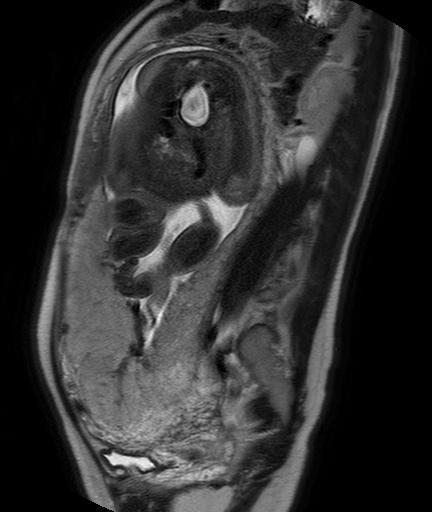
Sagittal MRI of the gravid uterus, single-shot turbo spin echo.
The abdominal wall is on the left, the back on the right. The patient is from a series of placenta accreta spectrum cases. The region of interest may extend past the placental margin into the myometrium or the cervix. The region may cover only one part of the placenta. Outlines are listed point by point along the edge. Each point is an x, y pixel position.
Measurements: The region of interest for placenta accreta spans about 60% of the picture's height. It fills about 12% of the picture.
Position of the region of interest for placenta accreta: outline (107, 168) (101, 259) (127, 317) (131, 344) (142, 356) (169, 296) (240, 228) (207, 298) (198, 353) (215, 387) (213, 423) (224, 438) (224, 457) (163, 463) (120, 450) (93, 435) (73, 403) (59, 357) (65, 287) (81, 219).